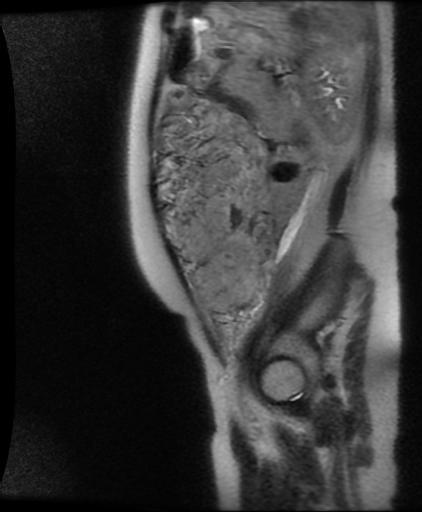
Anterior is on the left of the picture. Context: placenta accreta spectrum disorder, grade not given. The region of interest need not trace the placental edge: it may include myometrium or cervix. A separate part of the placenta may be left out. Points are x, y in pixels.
Sagittal MRI of a pregnant patient.
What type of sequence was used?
Single-shot TSE.
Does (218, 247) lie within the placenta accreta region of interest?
Yes, it is inside.
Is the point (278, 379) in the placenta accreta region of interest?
No, it lies outside the region.
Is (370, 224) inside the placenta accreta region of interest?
No, it is outside.